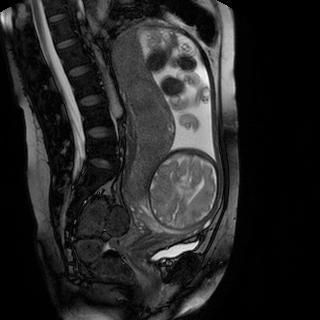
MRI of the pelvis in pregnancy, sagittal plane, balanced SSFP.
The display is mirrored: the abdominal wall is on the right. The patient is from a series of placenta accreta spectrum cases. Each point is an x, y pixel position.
Position of the fetal limb: (157, 60).
Position of the umbilical cord: (187, 120).
Position of the placenta: (131, 140).
Position of the fetal brain: (192, 201).
Position of the rectum or sigmoid colon: (113, 219).
Position of the cervix: (143, 243).
Position of the pubic bone: (184, 269).